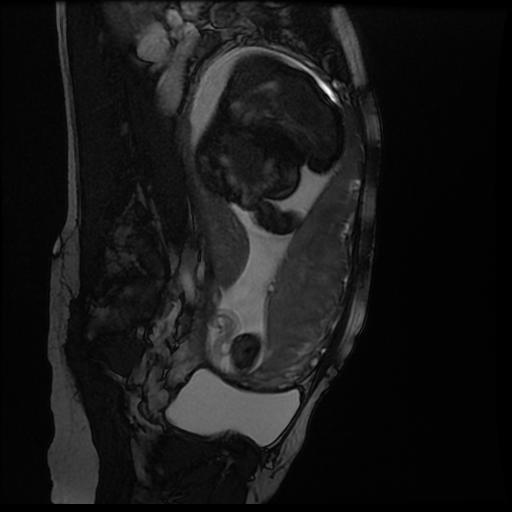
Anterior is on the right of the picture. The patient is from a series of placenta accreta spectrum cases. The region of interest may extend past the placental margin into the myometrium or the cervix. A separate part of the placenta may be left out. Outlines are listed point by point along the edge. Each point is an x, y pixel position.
Placental MRI, sagittal, balanced turbo field echo.
Placental region of interest: outline 348,111 347,150 299,224 276,270 266,313 263,362 248,375 225,374 212,367 247,391 293,386 322,360 333,333 346,289 363,174.
Measurements: At its thickest the region measures about 25% of its long extent. It fills about 6% of the picture.